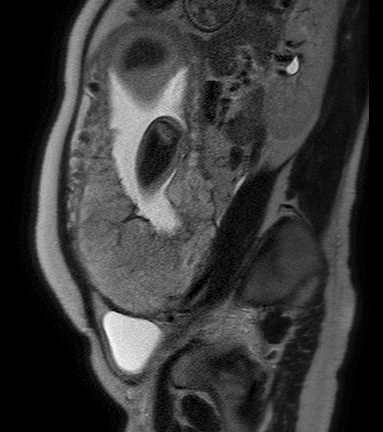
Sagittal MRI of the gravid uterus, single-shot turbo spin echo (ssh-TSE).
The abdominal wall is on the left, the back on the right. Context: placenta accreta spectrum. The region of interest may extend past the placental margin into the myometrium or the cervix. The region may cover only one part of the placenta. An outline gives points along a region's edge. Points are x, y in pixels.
Position of the region of interest for placenta accreta: outline 105,143 132,217 148,224 158,238 177,237 201,225 211,225 214,232 210,256 162,315 133,314 106,302 68,246 63,203 67,177.
- The region fills about 8% of the picture.